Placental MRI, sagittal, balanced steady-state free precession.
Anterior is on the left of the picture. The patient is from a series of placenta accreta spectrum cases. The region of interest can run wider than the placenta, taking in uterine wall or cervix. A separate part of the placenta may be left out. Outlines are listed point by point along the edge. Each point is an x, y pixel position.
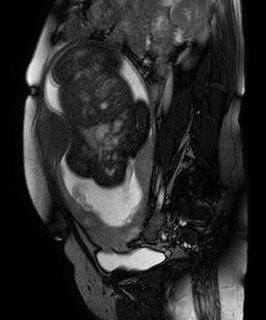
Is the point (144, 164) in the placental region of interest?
Yes, it lies within the region.
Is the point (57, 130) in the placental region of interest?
No.
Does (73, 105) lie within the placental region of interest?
No.
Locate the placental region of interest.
Placental region of interest: outline 152,137 154,138 153,184 143,224 136,238 126,243 125,251 117,253 113,248 110,251 104,251 92,241 63,202 50,169 53,159 58,155 58,165 63,184 68,195 81,209 91,213 107,227 127,228 136,217 144,192 135,172 136,157 148,139.